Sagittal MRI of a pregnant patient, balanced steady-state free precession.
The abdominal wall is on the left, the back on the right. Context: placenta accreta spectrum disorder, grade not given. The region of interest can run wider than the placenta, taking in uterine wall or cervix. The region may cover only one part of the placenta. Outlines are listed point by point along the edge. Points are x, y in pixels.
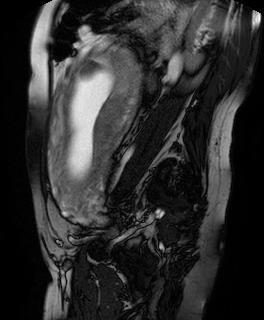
- The placental region of interest spans about 50% of the picture's height.
- At its thickest the region measures about 20% of its long extent.
Placental region of interest: outline (124, 43) (137, 50) (141, 67) (139, 103) (111, 162) (106, 186) (94, 197) (79, 188) (92, 166) (96, 119) (113, 91) (117, 75) (114, 48).